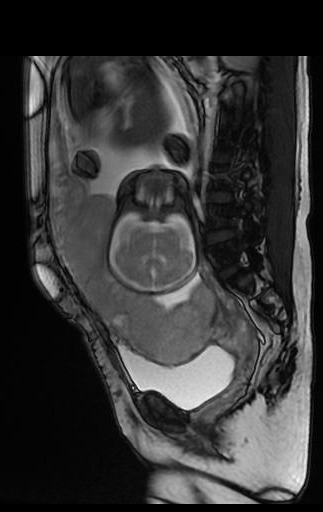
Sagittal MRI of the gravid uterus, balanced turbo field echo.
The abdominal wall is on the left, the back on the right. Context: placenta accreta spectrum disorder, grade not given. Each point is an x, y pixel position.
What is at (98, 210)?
Placenta.
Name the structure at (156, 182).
Fetal face or neck.
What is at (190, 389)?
Maternal bladder.
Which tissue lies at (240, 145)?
Maternal vertebral body.
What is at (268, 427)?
Subcutaneous fat.